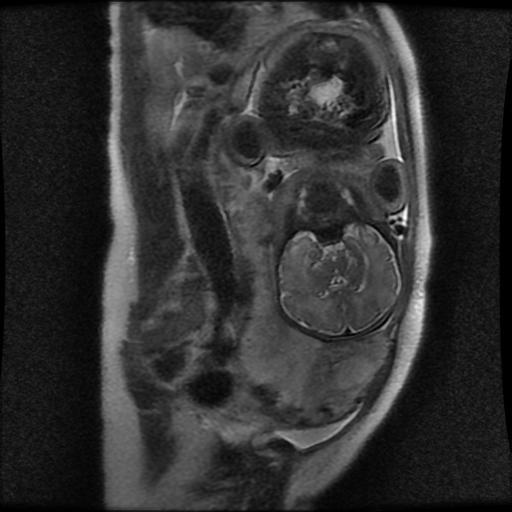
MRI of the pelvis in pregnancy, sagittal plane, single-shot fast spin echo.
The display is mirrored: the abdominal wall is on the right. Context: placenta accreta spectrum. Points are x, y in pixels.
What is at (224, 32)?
Maternal bowel.
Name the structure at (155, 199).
Paraspinal muscle.
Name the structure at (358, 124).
Fetal trunk.
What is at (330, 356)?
Placenta.